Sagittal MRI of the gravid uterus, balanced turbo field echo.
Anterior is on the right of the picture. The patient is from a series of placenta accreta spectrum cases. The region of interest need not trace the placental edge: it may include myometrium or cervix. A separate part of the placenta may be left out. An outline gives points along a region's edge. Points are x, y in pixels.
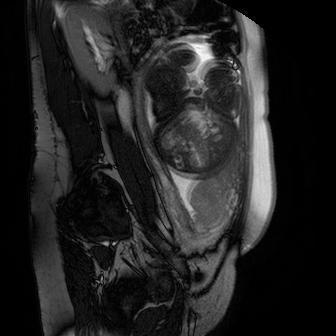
Measurements: The placental region of interest takes up about 3% of the picture's area.
Placental region of interest: outline 242,138 235,157 227,170 209,181 197,184 192,193 197,214 191,220 183,214 179,200 173,217 178,227 178,238 181,246 203,247 208,245 229,220 240,191 239,157.